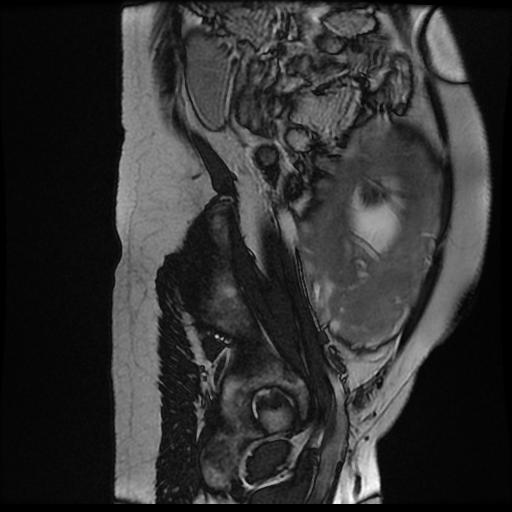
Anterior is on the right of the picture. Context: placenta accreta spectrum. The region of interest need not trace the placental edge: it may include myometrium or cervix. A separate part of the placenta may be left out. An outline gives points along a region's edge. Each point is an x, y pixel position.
Sagittal MRI of the gravid uterus, balanced steady-state free precession.
Position of the placenta accreta region of interest: outline 394,130 385,134 384,154 406,188 390,245 377,258 360,261 345,223 347,197 369,150 355,133 300,232 300,267 315,307 335,338 364,350 385,348 413,312 441,196 433,160.
- The region fills about 7% of the picture.